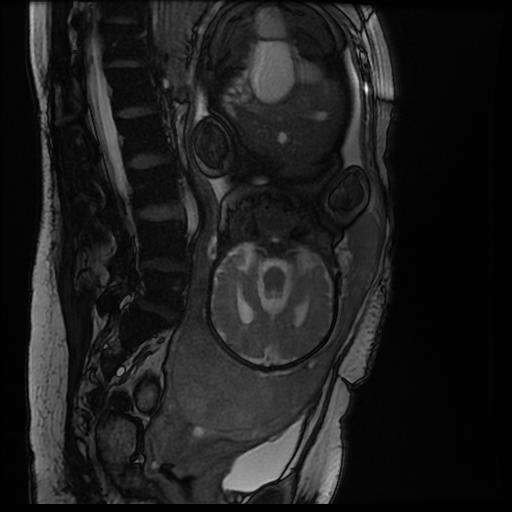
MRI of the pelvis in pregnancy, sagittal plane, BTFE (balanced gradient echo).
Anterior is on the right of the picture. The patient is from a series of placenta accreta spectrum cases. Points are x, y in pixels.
Position of the maternal vertebral body: (131, 86).
Position of the fetal trunk: (304, 101).
Position of the fetal face or neck: (263, 216).
Position of the fetal brain: (225, 301) and (317, 325).
Position of the placenta: (186, 370) and (257, 401).